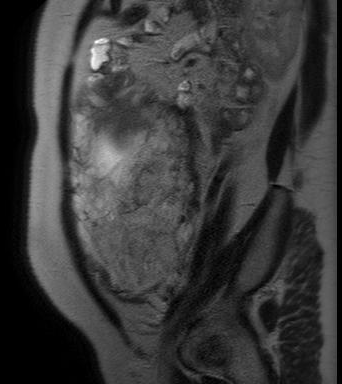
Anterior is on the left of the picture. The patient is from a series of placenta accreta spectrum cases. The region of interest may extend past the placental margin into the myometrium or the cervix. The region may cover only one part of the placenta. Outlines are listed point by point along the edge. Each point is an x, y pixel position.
Placental MRI, sagittal, single-shot turbo spin echo.
From top to bottom the region of interest for placenta accreta covers roughly 50% of the picture. It fills about 12% of the picture.
{"region of interest for placenta accreta": "outline (165, 100) (190, 112) (196, 214) (176, 285) (136, 301) (114, 294) (86, 259) (76, 237) (74, 202) (80, 177) (104, 175) (144, 147)"}